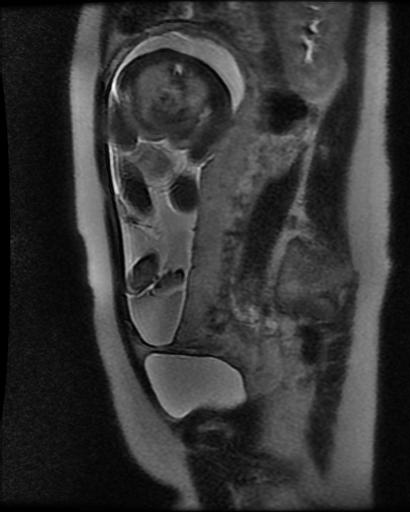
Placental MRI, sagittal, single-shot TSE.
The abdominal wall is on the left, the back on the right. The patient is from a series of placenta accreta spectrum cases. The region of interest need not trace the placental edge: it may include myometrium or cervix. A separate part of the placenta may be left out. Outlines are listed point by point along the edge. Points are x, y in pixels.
Placenta accreta region of interest: outline (254, 78) (261, 161) (228, 277) (227, 329) (199, 346) (177, 347) (196, 256) (199, 187) (206, 166) (235, 135).
- The region is at most about 20% as thick as it is long.